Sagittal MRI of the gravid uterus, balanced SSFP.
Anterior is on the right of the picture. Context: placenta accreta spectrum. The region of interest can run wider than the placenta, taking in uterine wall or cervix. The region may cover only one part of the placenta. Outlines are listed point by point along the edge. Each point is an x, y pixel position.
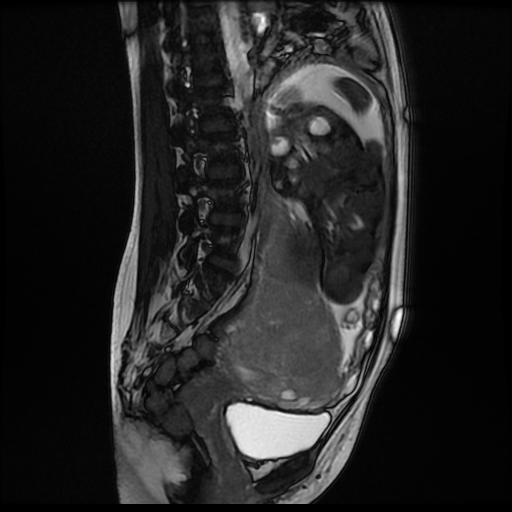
- The placental region of interest fills about 7% of the picture.
Placental region of interest: outline 266,200 260,200 244,302 218,333 214,364 180,389 192,417 232,399 310,412 336,395 340,349 332,317 317,284 308,288 297,279 287,259 288,220.